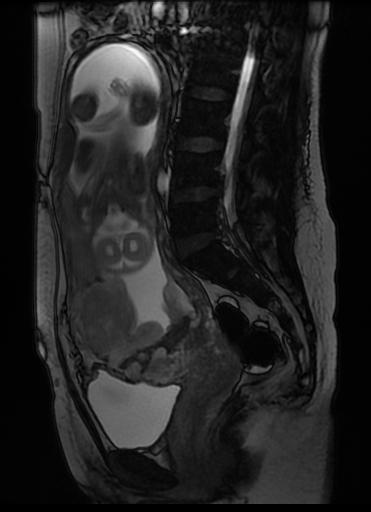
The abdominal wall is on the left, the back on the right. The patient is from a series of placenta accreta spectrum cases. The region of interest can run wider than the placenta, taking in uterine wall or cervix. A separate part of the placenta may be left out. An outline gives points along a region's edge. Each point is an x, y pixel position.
MRI of the pelvis in pregnancy, sagittal plane, balanced turbo field echo.
Placental region of interest: outline 64,178 88,226 98,275 123,280 136,312 134,328 152,322 165,334 172,318 161,295 167,284 160,263 162,251 169,248 177,263 206,291 239,365 236,384 224,398 174,383 155,386 143,380 131,382 97,363 90,368 93,377 82,395 73,353 57,321 64,311 66,270 54,197.
The region takes up about 10% of the picture's area. It spans about 45% of the picture's height.